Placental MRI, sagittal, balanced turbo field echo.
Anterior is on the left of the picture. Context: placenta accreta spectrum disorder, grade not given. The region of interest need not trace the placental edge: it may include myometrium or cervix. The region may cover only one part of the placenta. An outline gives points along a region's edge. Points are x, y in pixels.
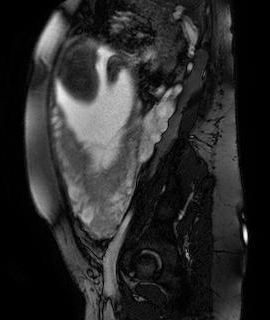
The placenta accreta region of interest fills about 7% of the picture. It spans about 45% of the picture's height.
Placenta accreta region of interest: outline 138,99 141,122 135,147 136,170 126,207 115,229 107,237 95,239 68,192 50,123 53,106 97,174 113,165 121,153.